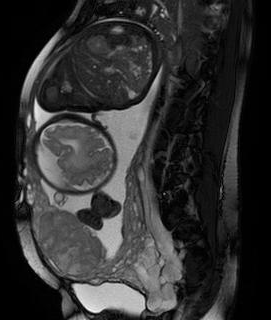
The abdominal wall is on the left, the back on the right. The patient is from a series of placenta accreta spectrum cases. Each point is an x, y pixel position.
Sagittal MRI of a pregnant patient, BTFE (balanced gradient echo).
Fetal trunk: (62, 101).
Amniotic fluid: (127, 127).
Fetal brain: (100, 162).
Fetal limb: (102, 206).
Placenta: (72, 253).
Maternal bladder: (92, 297).